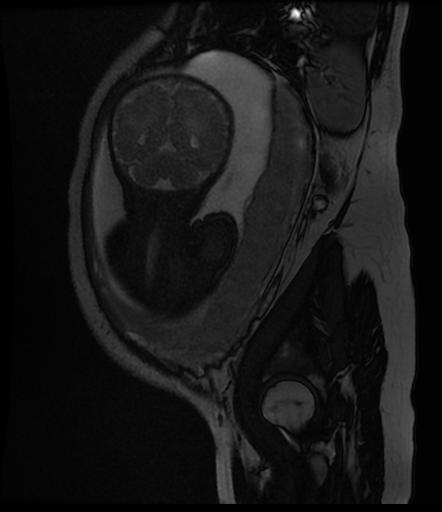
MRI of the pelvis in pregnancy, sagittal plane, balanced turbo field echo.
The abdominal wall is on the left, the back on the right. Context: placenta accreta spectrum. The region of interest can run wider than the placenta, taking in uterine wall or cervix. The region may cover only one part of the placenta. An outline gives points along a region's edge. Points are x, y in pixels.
Measurements: The placental region of interest spans about 60% of the picture's height. It takes up about 7% of the picture's area.
Position of the placental region of interest: outline 277,74 304,103 312,129 302,203 247,332 219,366 207,364 199,375 169,370 118,333 94,280 130,312 162,326 201,312 245,240 247,213 273,149.